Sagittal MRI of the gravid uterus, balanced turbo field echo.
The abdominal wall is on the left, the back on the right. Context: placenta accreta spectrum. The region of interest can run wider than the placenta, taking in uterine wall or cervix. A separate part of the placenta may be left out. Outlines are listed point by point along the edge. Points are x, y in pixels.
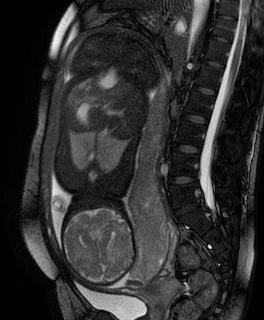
{"region of interest for placenta accreta": "outline 165,83 169,133 160,173 176,230 174,274 183,287 162,313 145,299 120,290 138,264 139,243 129,193 150,104"}
From top to bottom the region covers roughly 70% of the picture. It takes up about 8% of the picture's area.